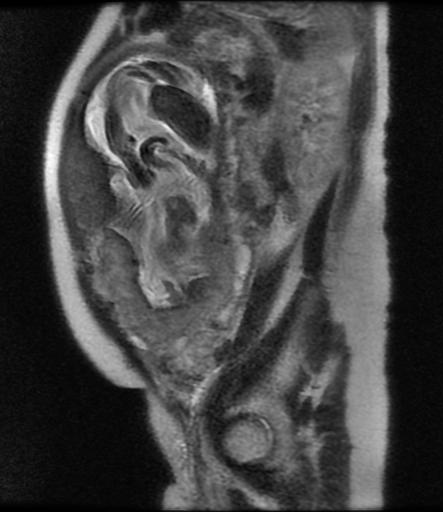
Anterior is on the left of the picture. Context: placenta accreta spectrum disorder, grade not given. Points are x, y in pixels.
Sagittal MRI of the gravid uterus, single-shot TSE.
Position of the fetal trunk: (194, 123).
Position of the placenta: (215, 240).
Position of the subcutaneous fat: (367, 421).
Position of the gluteal muscle: (333, 475).